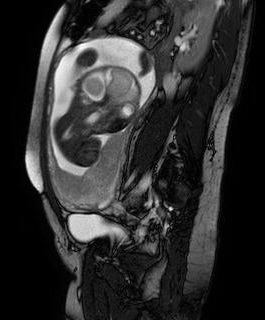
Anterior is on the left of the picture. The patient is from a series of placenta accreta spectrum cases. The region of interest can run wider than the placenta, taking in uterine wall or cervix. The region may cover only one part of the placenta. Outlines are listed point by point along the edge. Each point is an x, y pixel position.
Sagittal MRI of the gravid uterus, balanced SSFP, slices from one side toward the other.
Image 1: placental region of interest, outline 130,123 132,126 121,185 113,213 68,210 57,198 50,180 50,156 59,168 79,177 99,162 100,153 109,139.
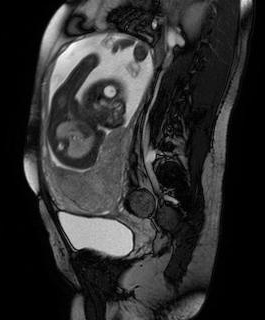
Image 2: region of interest, outline 123,127 131,127 126,155 127,185 123,193 123,207 134,217 150,222 153,230 148,241 139,238 124,224 109,217 81,216 67,212 52,200 44,177 44,146 51,164 76,171 89,171 98,160 107,135.
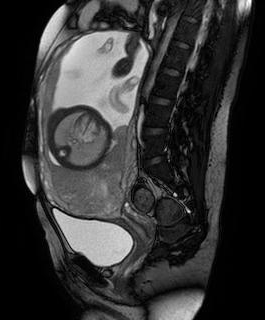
Image 3: region of interest, outline 125,125 135,128 137,151 137,169 126,199 149,220 155,235 148,244 117,224 76,217 53,205 40,178 42,157 67,171 86,172 101,167 119,142.
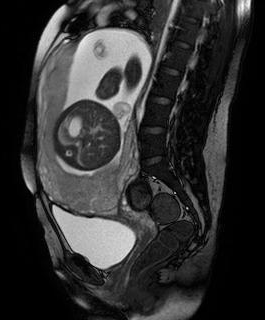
Image 4: region of interest, outline 67,39 73,45 67,68 65,95 51,131 51,157 62,172 69,176 93,175 120,160 133,122 136,166 127,180 122,202 130,211 147,214 154,231 147,241 129,225 117,219 72,212 49,198 44,190 37,166 37,88 45,62 57,46.
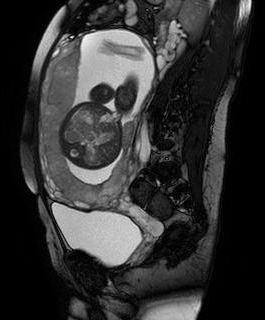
Image 5: region of interest, outline 68,48 76,48 78,55 75,64 76,90 60,120 56,142 66,168 75,179 94,185 103,183 111,175 114,165 124,152 127,123 141,118 137,134 137,167 119,211 87,211 75,208 54,200 46,192 39,162 41,80 49,60.
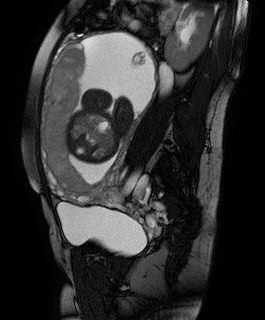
Image 6: region of interest, outline 68,43 83,49 82,70 75,78 78,97 64,135 66,158 81,178 90,184 98,183 133,131 119,172 125,203 118,208 83,206 53,193 42,164 39,122 44,89 52,59.
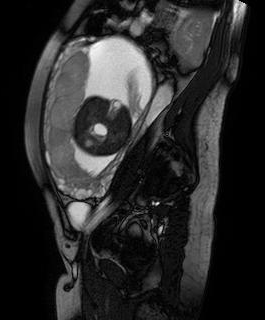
Image 7: region of interest, outline 80,51 87,62 83,93 68,135 73,163 88,175 97,175 113,162 116,165 101,194 83,200 56,186 42,156 42,114 49,81 59,62.
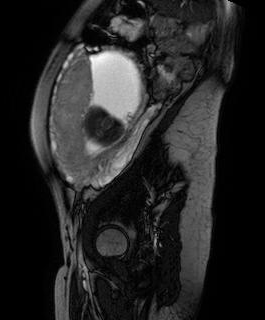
Image 8: region of interest, outline 74,58 87,59 89,71 90,90 81,111 84,149 95,156 120,144 117,171 98,187 73,184 51,149 49,111 56,77.